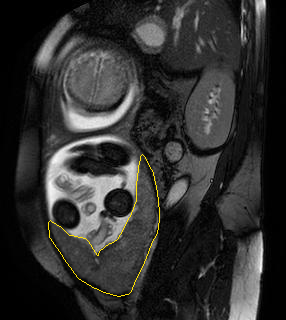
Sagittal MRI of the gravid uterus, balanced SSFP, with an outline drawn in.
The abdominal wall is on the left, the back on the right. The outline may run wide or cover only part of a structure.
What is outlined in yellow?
The region of interest for placenta accreta. It fills about 6% of the picture. From top to bottom the region covers roughly 45% of the picture.